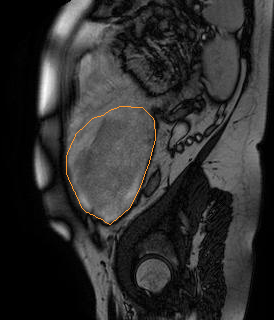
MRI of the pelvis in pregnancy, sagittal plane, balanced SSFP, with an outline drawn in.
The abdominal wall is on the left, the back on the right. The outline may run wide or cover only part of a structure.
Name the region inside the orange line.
The placenta accreta region of interest. At its thickest the region measures about 65% of its long extent. It takes up about 8% of the picture's area.